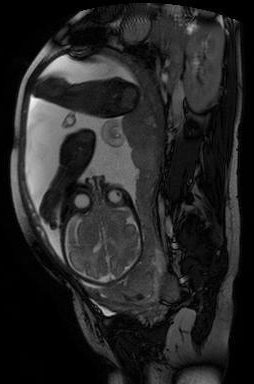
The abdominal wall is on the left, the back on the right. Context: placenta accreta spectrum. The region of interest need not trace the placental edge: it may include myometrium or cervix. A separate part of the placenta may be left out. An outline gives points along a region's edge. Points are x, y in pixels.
MRI of the pelvis in pregnancy, sagittal plane, balanced turbo field echo.
- The region of interest for placenta accreta spans about 60% of the picture's height.
- It is at most about 20% as thick as it is long.
Region of interest for placenta accreta: outline (147, 90) (160, 99) (165, 120) (158, 179) (158, 219) (169, 268) (160, 286) (163, 308) (154, 317) (142, 320) (129, 311) (100, 304) (86, 288) (117, 284) (138, 261) (144, 236) (136, 184) (139, 171) (134, 162) (131, 140) (122, 125).